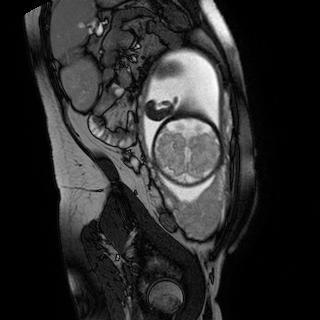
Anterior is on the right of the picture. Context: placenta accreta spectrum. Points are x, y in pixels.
Sagittal MRI of the gravid uterus, BTFE (balanced gradient echo).
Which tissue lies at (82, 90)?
Maternal kidney.
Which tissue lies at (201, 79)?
Amniotic fluid.
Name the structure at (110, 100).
Maternal bowel.
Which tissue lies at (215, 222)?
Placenta.